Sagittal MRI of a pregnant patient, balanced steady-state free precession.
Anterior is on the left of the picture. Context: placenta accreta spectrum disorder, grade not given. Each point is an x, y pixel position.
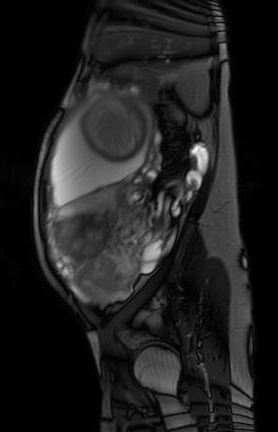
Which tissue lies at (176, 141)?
Maternal bowel.
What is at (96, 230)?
Placenta.
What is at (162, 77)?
Maternal liver.
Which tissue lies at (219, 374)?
Gluteal muscle.
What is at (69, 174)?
Amniotic fluid.